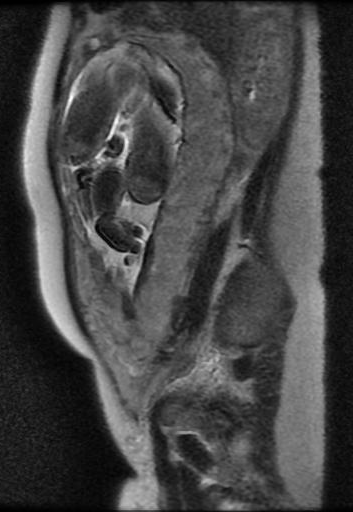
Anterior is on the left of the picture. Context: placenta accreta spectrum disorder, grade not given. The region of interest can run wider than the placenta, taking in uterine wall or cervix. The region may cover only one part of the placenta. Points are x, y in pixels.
Sagittal MRI of the gravid uterus.
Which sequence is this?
Single-shot TSE.
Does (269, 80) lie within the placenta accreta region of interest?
No, it is outside.
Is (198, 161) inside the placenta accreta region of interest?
Yes, it is inside.
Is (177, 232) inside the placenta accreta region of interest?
Yes, it is inside.